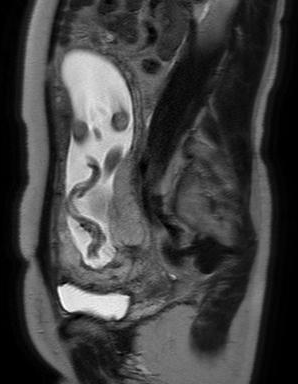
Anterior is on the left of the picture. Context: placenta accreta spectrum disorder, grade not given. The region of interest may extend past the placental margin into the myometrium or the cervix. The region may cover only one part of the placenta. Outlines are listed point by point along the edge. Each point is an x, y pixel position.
MRI of the pelvis in pregnancy, sagittal plane.
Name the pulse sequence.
Single-shot turbo spin echo.
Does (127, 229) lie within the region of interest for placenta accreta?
Yes, it is inside.
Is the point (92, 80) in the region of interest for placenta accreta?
No.
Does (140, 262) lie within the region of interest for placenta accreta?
Yes, it lies within the region.
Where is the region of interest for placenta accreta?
Region of interest for placenta accreta: outline 132,154 137,155 142,208 158,263 170,274 170,289 165,296 134,304 131,295 125,292 96,293 66,282 57,285 52,279 49,239 56,196 77,259 92,273 103,271 114,259 114,244 109,234 109,208 114,184 121,163.